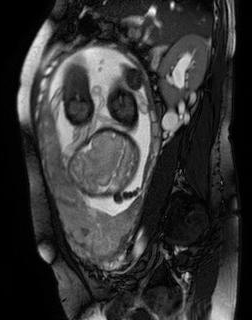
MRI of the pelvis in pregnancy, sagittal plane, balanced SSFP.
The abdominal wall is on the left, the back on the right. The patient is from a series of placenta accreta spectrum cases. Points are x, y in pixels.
Maternal bowel: (88, 27).
Amniotic fluid: (103, 64) and (142, 136).
Fetal limb: (77, 88).
Fetal brain: (73, 162).
Placenta: (55, 179).
Iliopsoas muscle: (159, 234).